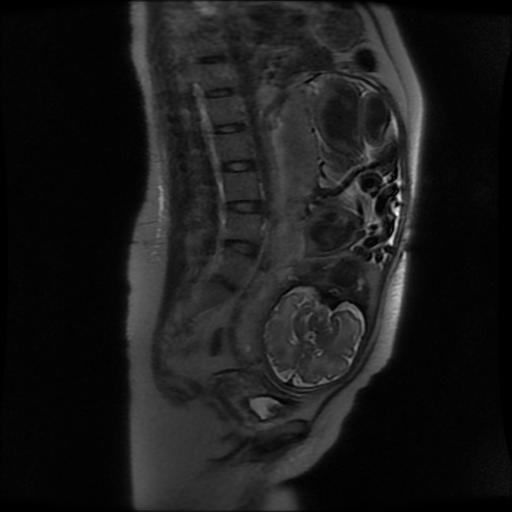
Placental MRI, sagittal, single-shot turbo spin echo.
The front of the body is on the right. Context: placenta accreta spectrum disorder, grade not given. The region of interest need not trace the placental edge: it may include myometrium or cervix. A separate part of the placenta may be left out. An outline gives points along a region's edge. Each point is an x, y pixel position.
At its thickest the placenta accreta region of interest measures about 15% of its long extent.
Placenta accreta region of interest: outline (302, 75) (280, 92) (262, 115) (270, 154) (271, 202) (258, 271) (232, 331) (243, 362) (237, 369) (214, 371) (211, 386) (212, 392) (232, 400) (248, 396) (263, 383) (257, 359) (264, 316) (293, 275) (303, 246) (317, 151).